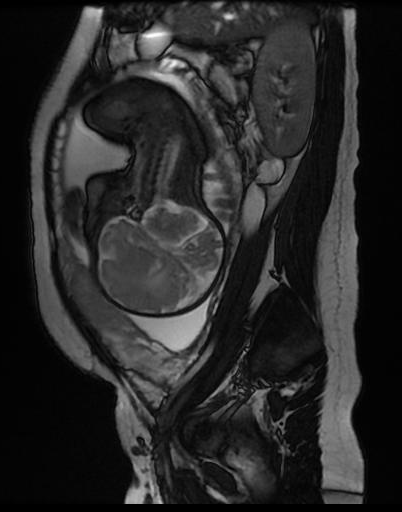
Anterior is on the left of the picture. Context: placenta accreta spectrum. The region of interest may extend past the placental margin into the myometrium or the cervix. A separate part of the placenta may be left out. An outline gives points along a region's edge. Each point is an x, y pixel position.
MRI of the pelvis in pregnancy, sagittal plane, balanced turbo field echo.
The placental region of interest takes up about 3% of the picture's area.
Placental region of interest: outline 62,238 108,304 142,334 179,356 198,347 195,362 176,383 156,383 118,365 72,300 61,269.